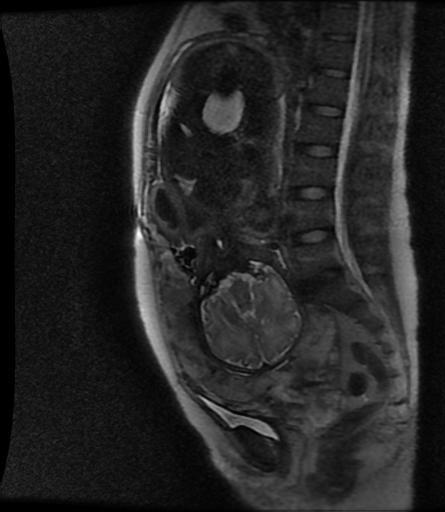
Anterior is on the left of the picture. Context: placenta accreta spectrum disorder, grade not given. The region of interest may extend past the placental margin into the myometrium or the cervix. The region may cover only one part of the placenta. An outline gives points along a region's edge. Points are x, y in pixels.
Sagittal MRI of a pregnant patient, single-shot turbo spin echo (ssh-TSE).
{"region of interest for placenta accreta": "outline 150,228 166,242 188,278 192,322 201,354 230,371 244,376 279,371 300,350 308,332 307,301 318,301 337,323 338,405 330,423 307,428 281,418 233,411 189,385 166,333 160,266"}
From top to bottom the region covers roughly 40% of the picture.